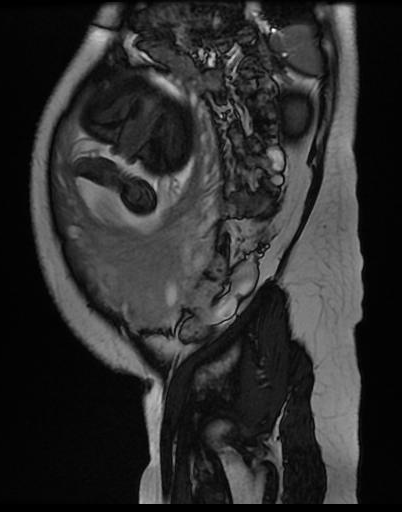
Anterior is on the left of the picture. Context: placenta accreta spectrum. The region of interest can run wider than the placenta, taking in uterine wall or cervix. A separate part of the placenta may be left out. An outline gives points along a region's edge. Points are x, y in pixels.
Sagittal MRI of a pregnant patient, balanced steady-state free precession.
The placenta accreta region of interest takes up about 8% of the picture's area.
Position of the placenta accreta region of interest: outline (204, 103) (218, 153) (219, 230) (173, 331) (136, 335) (99, 302) (58, 224) (51, 189) (58, 139) (67, 121) (65, 161) (90, 215) (112, 229) (154, 235) (198, 164) (195, 118).